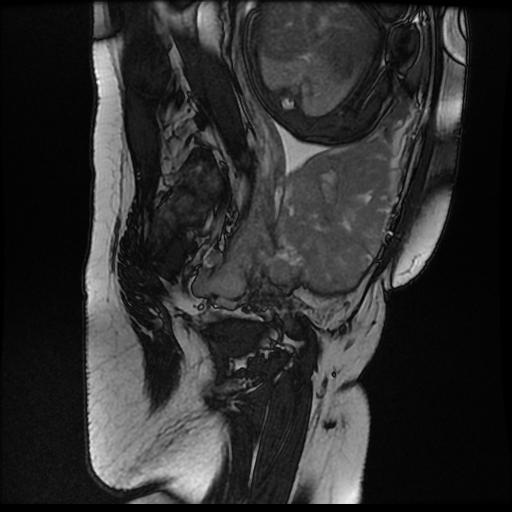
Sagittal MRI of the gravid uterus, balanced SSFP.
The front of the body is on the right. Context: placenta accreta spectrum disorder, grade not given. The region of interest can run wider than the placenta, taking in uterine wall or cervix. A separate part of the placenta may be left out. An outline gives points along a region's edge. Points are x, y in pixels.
Position of the placental region of interest: outline 395,93 371,133 288,175 275,130 247,104 250,192 219,263 194,273 200,293 217,306 262,306 283,301 302,284 326,298 357,290 397,209 419,131 421,108.
The region takes up about 10% of the picture's area.